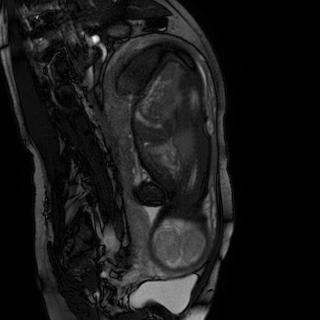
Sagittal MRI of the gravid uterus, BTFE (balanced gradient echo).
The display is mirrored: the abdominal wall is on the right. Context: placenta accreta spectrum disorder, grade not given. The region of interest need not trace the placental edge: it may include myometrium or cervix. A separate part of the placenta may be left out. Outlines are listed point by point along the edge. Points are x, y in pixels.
Placenta accreta region of interest: outline (148, 37) (128, 39) (111, 57) (104, 75) (104, 104) (105, 115) (120, 155) (124, 204) (134, 262) (142, 273) (165, 279) (148, 259) (145, 247) (149, 232) (148, 217) (131, 195) (127, 108) (112, 87) (121, 64) (146, 44).
- The region takes up about 4% of the picture's area.